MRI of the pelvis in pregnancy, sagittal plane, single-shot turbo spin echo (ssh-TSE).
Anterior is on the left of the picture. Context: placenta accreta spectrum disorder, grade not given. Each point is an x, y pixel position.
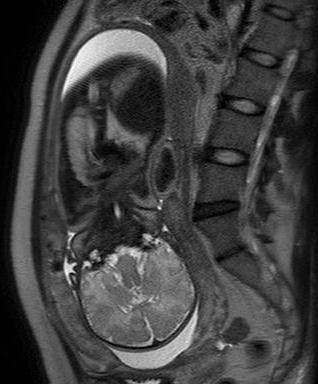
Position of the amniotic fluid: (144, 46).
Position of the maternal vertebral body: (248, 76) and (235, 130).
Position of the fetal trunk: (142, 108).
Position of the fetal face or neck: (111, 232).
Position of the myometrium: (187, 240).
Position of the fetal brain: (162, 324).